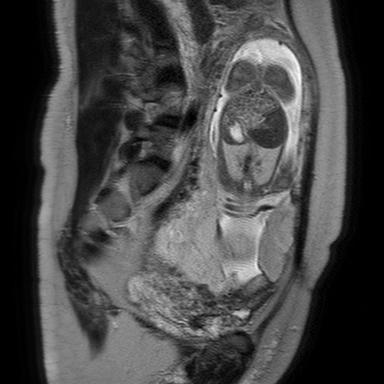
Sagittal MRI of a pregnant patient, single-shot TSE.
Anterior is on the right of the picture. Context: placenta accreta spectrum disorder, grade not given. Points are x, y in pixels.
Position of the maternal bowel: (251, 22).
Position of the paraspinal muscle: (99, 48) and (97, 132).
Position of the placenta: (172, 233).
Position of the subcutaneous fat: (268, 354).
Position of the pubic bone: (207, 360).